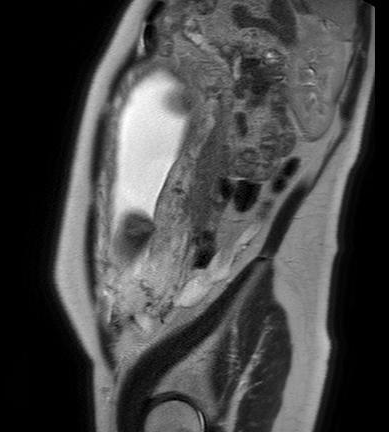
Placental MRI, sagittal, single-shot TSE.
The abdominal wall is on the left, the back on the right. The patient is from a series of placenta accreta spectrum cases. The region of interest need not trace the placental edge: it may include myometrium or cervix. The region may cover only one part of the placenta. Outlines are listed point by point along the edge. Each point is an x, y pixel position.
Placenta accreta region of interest: outline (219, 114) (226, 117) (220, 169) (172, 304) (165, 312) (140, 310) (127, 315) (115, 312) (100, 288) (97, 268) (102, 253) (110, 270) (121, 277) (133, 275) (146, 265) (157, 224) (155, 203) (175, 162) (198, 128) (208, 117).
The region spans about 45% of the picture's height. At its thickest the region measures about 20% of its long extent.